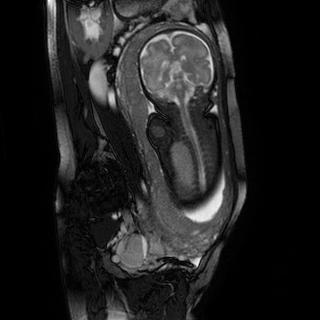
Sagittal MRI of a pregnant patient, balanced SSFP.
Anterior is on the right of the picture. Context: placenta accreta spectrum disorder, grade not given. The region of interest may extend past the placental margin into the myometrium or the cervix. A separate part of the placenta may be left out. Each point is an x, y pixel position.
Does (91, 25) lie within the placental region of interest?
No.